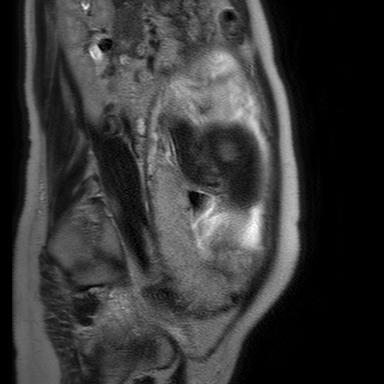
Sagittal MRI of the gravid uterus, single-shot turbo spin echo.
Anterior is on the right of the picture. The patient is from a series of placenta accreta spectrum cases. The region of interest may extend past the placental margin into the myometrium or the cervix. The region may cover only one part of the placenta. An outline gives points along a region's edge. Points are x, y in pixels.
The placental region of interest spans about 40% of the picture's height. At its thickest the region measures about 30% of its long extent.
{"placental region of interest": "outline 157,150 147,154 146,186 153,238 165,271 193,313 231,304 265,259 265,247 256,252 220,245 214,259 202,260 192,243 175,171"}